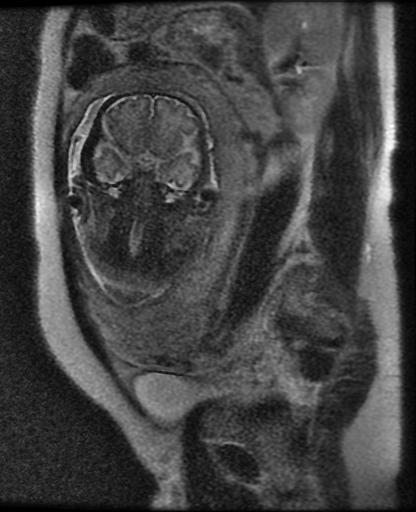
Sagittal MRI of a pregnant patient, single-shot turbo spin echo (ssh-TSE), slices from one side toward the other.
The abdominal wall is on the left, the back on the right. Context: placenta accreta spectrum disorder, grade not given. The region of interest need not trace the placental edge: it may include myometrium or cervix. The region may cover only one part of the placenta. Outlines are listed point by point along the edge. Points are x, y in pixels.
Image 1: placental region of interest, outline (141, 66) (189, 66) (218, 83) (247, 128) (254, 165) (219, 295) (181, 363) (158, 368) (135, 364) (102, 342) (92, 311) (145, 307) (204, 262) (217, 223) (219, 182) (208, 114) (195, 97) (178, 90) (113, 89) (83, 100) (83, 88) (95, 77).
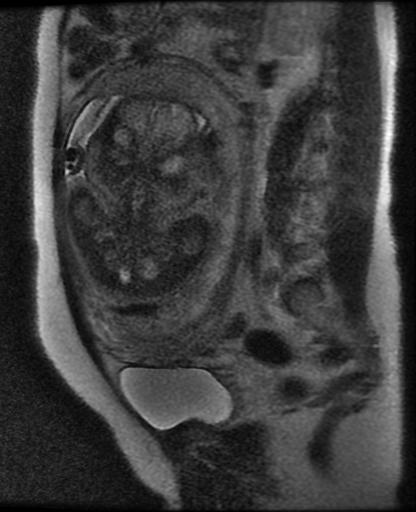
Image 2: region of interest, outline (155, 56) (203, 64) (250, 116) (246, 223) (221, 328) (205, 353) (176, 364) (133, 365) (103, 341) (118, 322) (159, 310) (193, 288) (218, 220) (220, 145) (208, 115) (173, 93) (132, 90) (81, 101) (82, 88) (98, 70).
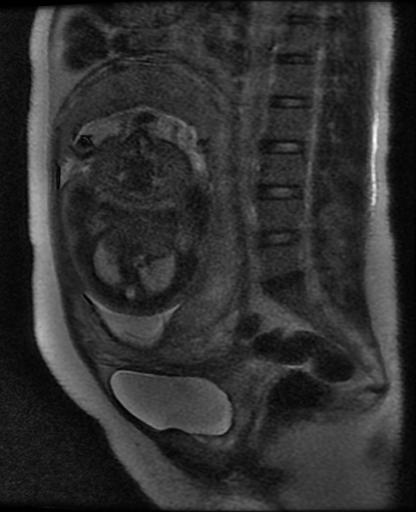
Image 3: region of interest, outline (139, 57) (173, 57) (207, 77) (232, 104) (246, 299) (227, 359) (212, 366) (151, 366) (204, 285) (212, 260) (214, 181) (195, 131) (182, 118) (127, 103) (79, 124) (57, 161) (53, 125) (72, 88) (100, 66).
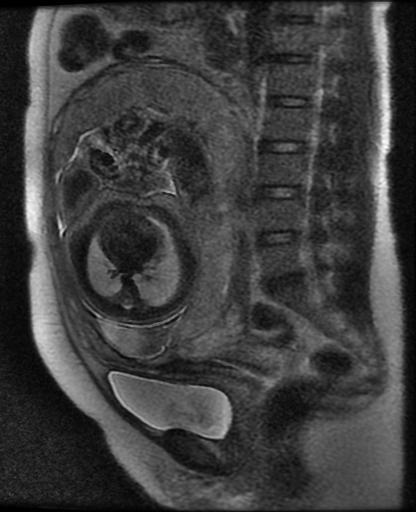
Image 4: region of interest, outline (144, 58) (176, 63) (215, 84) (245, 114) (251, 170) (242, 207) (243, 326) (292, 355) (278, 384) (259, 396) (149, 367) (175, 338) (200, 282) (215, 179) (205, 135) (182, 112) (132, 104) (79, 133) (62, 167) (51, 167) (54, 122) (68, 100) (84, 82).
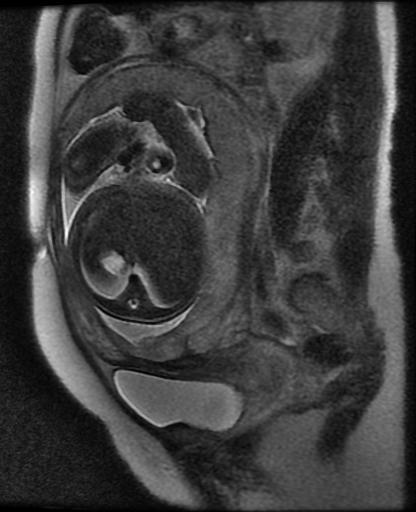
Image 5: region of interest, outline (135, 55) (211, 71) (259, 122) (267, 159) (251, 223) (246, 329) (292, 348) (291, 370) (274, 385) (191, 376) (130, 359) (141, 345) (170, 335) (196, 308) (211, 262) (205, 207) (218, 184) (200, 112) (165, 90) (128, 91) (57, 150) (63, 114) (81, 88).
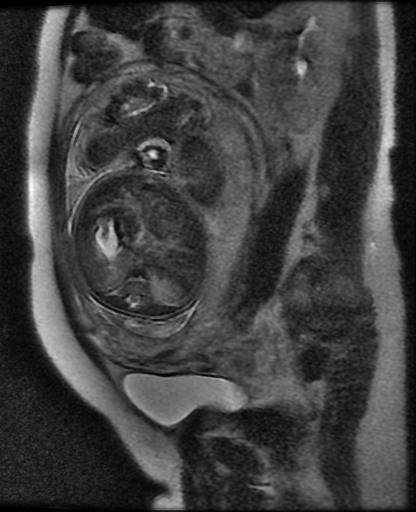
Image 6: region of interest, outline (151, 61) (181, 66) (213, 81) (244, 108) (263, 145) (264, 194) (249, 232) (231, 312) (217, 339) (199, 359) (184, 369) (168, 372) (134, 370) (104, 354) (96, 343) (96, 321) (97, 317) (116, 329) (146, 335) (180, 332) (195, 318) (213, 265) (215, 221) (223, 206) (226, 182) (208, 100) (201, 91) (178, 81) (134, 79) (111, 87) (72, 115) (92, 82) (120, 68).
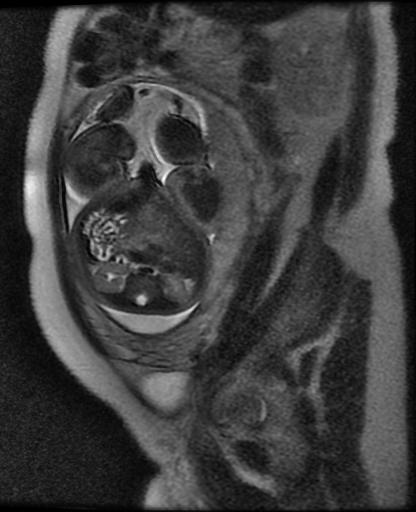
Image 7: region of interest, outline (188, 81) (220, 95) (243, 119) (263, 162) (270, 206) (211, 338) (194, 361) (170, 368) (109, 354) (180, 329) (197, 313) (209, 283) (226, 195) (206, 108).